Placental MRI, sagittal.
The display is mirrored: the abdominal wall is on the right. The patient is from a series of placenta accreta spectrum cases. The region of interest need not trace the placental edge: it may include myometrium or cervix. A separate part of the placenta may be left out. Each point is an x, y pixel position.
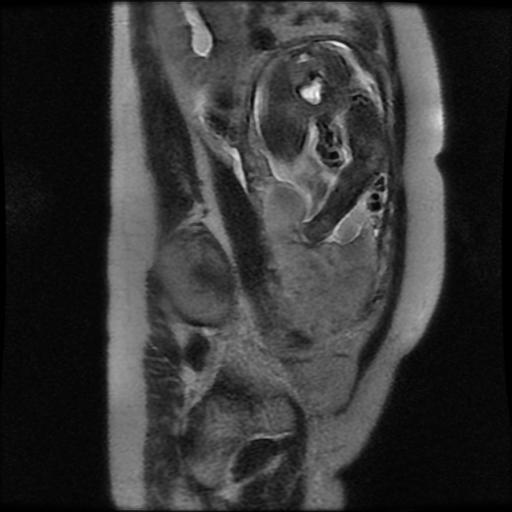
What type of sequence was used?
Single-shot turbo spin echo (ssh-TSE).
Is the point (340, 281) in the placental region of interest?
Yes, it is inside.